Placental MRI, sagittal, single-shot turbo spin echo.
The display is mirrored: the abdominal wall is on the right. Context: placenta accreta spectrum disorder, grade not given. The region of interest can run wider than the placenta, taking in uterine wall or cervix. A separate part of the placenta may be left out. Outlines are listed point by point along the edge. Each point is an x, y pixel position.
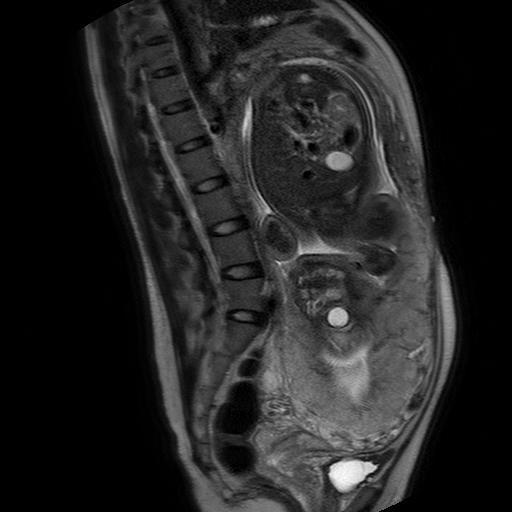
Position of the placenta accreta region of interest: outline 405,226 381,295 374,361 361,396 349,394 324,368 307,328 281,298 283,315 263,365 272,422 259,434 274,464 291,465 310,454 377,451 420,405 431,374 430,292 427,267.
The region spans about 45% of the picture's height. It fills about 8% of the picture.